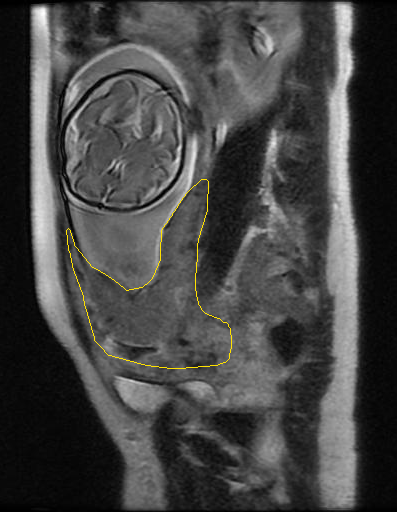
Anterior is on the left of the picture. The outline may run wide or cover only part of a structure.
MRI of the pelvis in pregnancy, sagittal plane, single-shot fast spin echo, with an outline drawn in.
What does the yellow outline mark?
The placental region of interest. It spans about 35% of the picture's height.